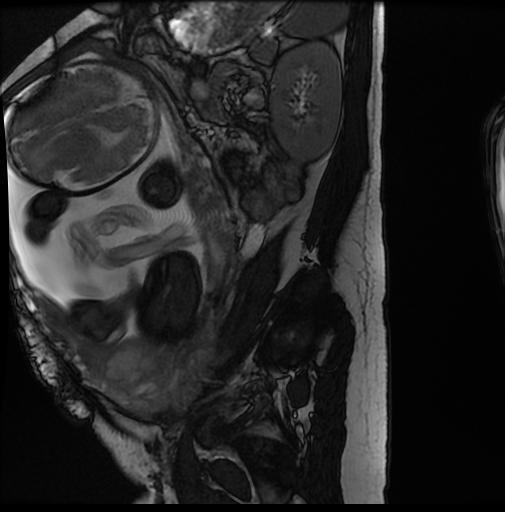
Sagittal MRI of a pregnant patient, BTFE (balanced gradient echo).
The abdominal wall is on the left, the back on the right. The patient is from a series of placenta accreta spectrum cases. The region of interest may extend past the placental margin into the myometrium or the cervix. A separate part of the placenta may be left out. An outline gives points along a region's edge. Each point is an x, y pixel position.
Position of the placental region of interest: outline (180, 129) (200, 149) (226, 196) (239, 233) (238, 279) (192, 398) (166, 418) (145, 418) (88, 382) (33, 314) (29, 289) (99, 343) (175, 345) (188, 338) (207, 304) (211, 265).
Measurements: The region fills about 6% of the picture. It spans about 55% of the picture's height.